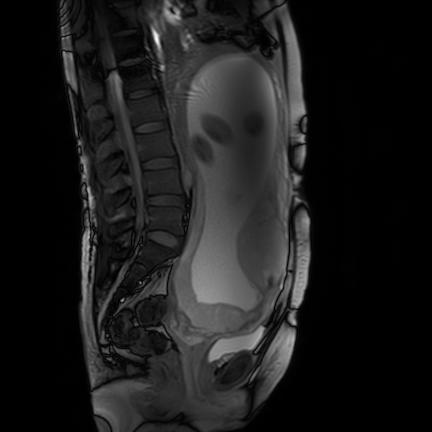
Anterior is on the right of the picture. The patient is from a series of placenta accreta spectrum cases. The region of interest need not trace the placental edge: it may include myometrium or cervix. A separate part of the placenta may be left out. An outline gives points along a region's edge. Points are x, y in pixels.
Sagittal MRI of a pregnant patient, BTFE (balanced gradient echo).
Position of the placental region of interest: outline 272,166 266,185 239,233 240,258 265,299 251,311 223,304 196,304 189,280 204,210 198,174 192,224 169,275 165,320 170,330 193,345 253,329 273,306 285,276 287,242 278,201 278,181.
The region takes up about 5% of the picture's area. It spans about 40% of the picture's height.